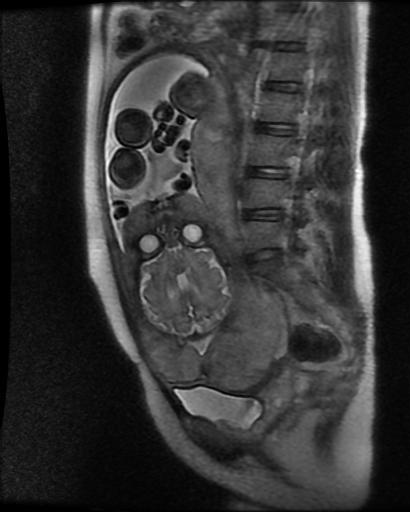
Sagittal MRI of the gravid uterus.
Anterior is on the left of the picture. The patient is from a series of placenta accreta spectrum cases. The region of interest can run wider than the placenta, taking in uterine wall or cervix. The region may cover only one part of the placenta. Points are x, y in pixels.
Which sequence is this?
Single-shot fast spin echo.
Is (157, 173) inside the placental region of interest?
No, it is outside.
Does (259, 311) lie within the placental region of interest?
Yes.